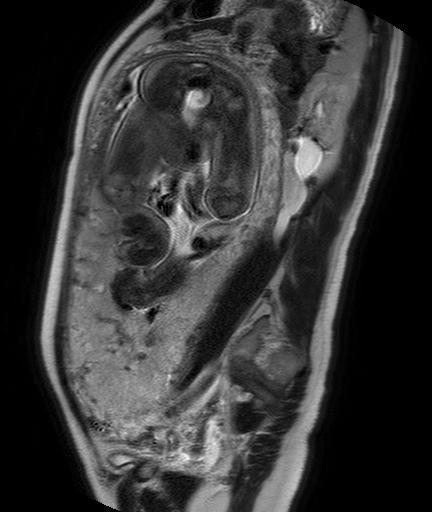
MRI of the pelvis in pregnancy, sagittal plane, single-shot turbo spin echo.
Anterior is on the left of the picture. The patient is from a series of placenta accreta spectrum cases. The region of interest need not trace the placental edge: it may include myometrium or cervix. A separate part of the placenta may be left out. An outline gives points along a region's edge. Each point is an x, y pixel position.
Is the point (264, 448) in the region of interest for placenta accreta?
No.
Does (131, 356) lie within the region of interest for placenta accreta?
Yes, it is inside.
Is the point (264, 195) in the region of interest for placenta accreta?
No, it is outside.
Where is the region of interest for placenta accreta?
Region of interest for placenta accreta: outline 99,167 112,214 107,282 117,308 151,317 236,238 181,356 162,415 166,426 150,436 124,436 92,424 65,358 76,240.